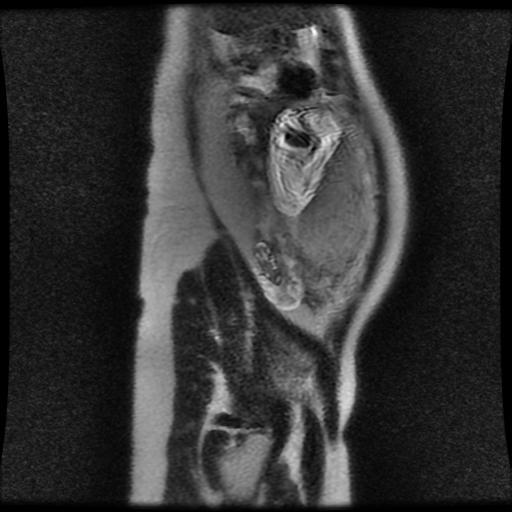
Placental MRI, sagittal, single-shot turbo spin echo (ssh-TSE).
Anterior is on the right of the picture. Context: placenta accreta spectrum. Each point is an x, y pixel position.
Maternal bowel: (296, 83).
Placenta: (324, 215).
Gluteal muscle: (194, 346).
Hip bone: (264, 409).
Subcutaneous fat: (155, 419).
Hip or thigh muscle: (312, 464).